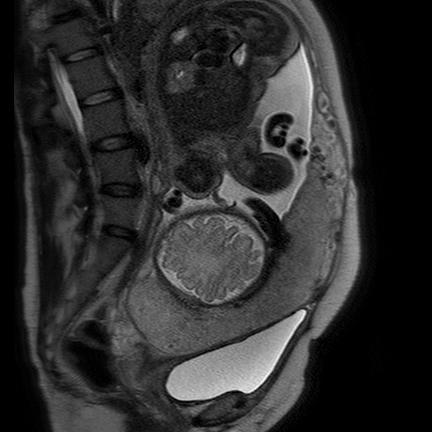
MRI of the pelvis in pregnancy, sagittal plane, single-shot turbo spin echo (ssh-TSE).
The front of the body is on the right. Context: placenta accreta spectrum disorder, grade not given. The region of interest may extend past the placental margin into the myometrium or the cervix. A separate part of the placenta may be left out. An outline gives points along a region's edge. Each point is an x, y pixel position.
The placenta accreta region of interest fills about 9% of the picture. From top to bottom the region covers roughly 55% of the picture.
{"placenta accreta region of interest": "outline 314,157 308,179 284,218 286,252 262,288 229,310 192,311 147,275 158,215 111,324 113,353 140,350 119,363 128,380 156,385 196,354 288,316 325,285 345,218 330,167"}